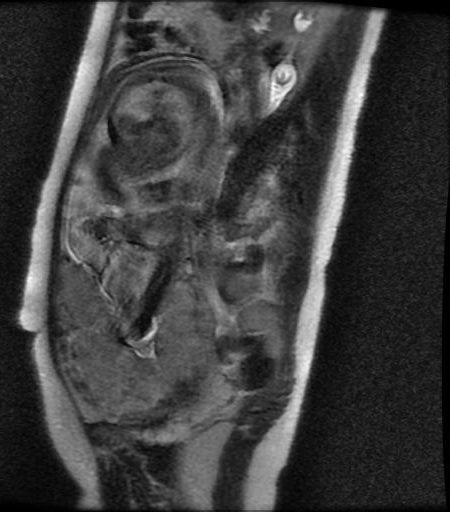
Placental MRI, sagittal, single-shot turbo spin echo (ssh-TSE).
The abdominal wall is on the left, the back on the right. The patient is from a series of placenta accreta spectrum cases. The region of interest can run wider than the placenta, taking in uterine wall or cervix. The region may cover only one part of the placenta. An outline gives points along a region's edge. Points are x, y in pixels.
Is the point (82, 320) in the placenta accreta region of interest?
Yes.
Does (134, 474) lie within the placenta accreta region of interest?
No.
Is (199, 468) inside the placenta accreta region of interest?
No, it is outside.
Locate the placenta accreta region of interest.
Placenta accreta region of interest: outline 193,248 219,382 168,427 118,420 86,402 61,351 52,285 62,257 83,273 125,342 149,356 159,338 160,308.